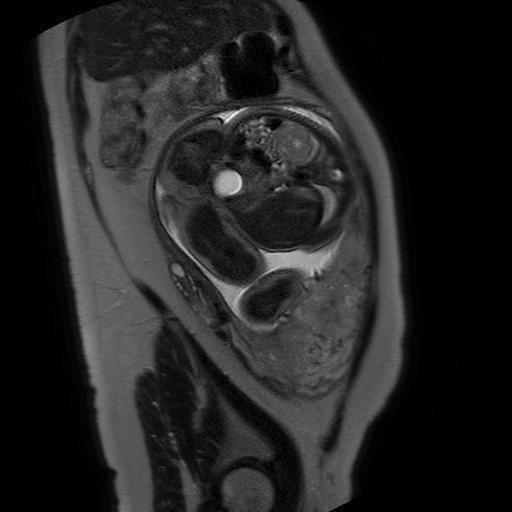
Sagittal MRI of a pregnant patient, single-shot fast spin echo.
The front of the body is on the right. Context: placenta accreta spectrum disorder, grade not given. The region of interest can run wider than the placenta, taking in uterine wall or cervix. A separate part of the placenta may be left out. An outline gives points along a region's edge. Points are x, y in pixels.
Position of the placenta accreta region of interest: outline (365, 197) (322, 282) (278, 327) (249, 328) (231, 313) (231, 336) (254, 375) (277, 394) (317, 398) (357, 354) (372, 259) (372, 213).
At its thickest the region measures about 35% of its long extent. It takes up about 5% of the picture's area.